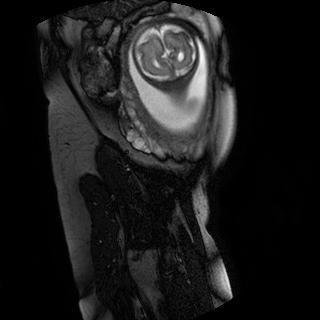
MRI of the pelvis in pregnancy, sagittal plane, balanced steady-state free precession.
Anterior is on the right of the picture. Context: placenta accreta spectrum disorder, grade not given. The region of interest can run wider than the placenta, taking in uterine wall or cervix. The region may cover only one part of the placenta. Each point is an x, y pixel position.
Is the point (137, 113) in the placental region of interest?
Yes, it is inside.
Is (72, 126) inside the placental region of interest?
No.